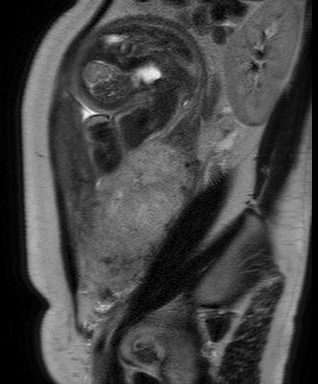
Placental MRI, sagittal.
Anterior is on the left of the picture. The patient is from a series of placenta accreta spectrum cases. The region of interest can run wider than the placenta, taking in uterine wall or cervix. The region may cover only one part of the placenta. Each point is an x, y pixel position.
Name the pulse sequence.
Single-shot fast spin echo.
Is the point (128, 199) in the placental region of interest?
Yes.
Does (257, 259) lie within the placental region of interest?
No, it is outside.
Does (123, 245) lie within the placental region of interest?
Yes.